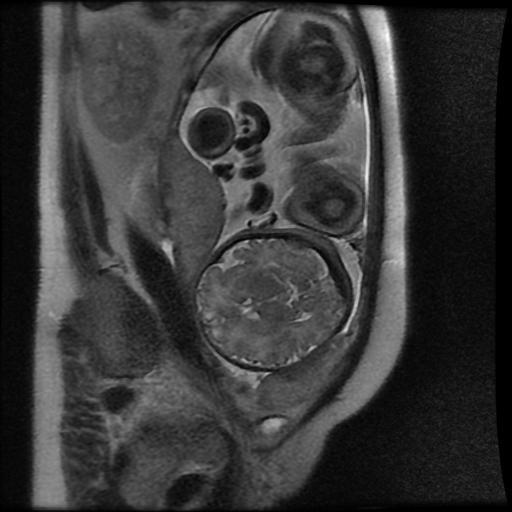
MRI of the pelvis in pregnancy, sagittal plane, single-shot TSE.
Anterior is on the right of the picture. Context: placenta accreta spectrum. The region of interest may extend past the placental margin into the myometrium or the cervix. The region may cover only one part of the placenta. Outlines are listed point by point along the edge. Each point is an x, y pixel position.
The placental region of interest takes up about 4% of the picture's area. From top to bottom the region covers roughly 55% of the picture.
Placental region of interest: outline 173,134 162,150 157,189 169,225 171,261 185,312 219,388 242,411 280,413 325,385 349,334 294,367 272,373 253,391 224,366 202,332 192,299 192,281 219,229 220,187 185,149 182,139.